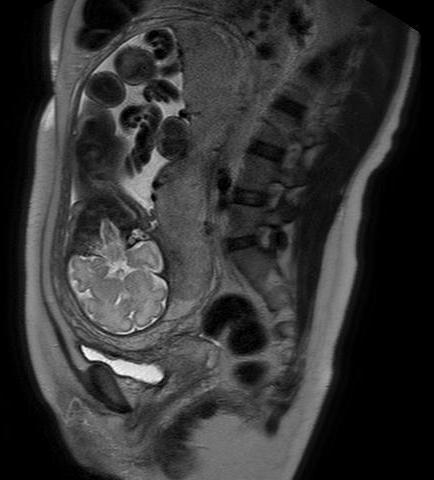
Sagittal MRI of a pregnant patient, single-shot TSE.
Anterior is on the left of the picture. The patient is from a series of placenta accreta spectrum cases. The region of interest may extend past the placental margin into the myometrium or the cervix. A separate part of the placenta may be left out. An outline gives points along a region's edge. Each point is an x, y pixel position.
Position of the placental region of interest: outline (163, 7) (207, 12) (237, 28) (251, 47) (253, 67) (242, 116) (210, 183) (216, 283) (198, 310) (172, 321) (163, 319) (171, 275) (153, 194) (161, 172) (187, 155) (195, 131) (179, 37) (166, 24) (133, 19).
The region takes up about 8% of the picture's area. From top to bottom the region covers roughly 65% of the picture.